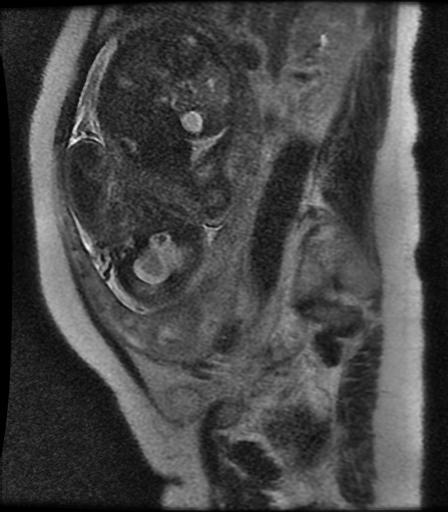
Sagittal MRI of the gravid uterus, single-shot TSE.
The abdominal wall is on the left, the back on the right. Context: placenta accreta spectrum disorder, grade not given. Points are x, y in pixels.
Position of the fetal trunk: (133, 114) and (164, 149).
Position of the iliopsoas muscle: (279, 206) and (266, 255).
Position of the placenta: (190, 309) and (133, 339).
Position of the femoral head: (309, 437).
Position of the subcutaneous fat: (388, 447).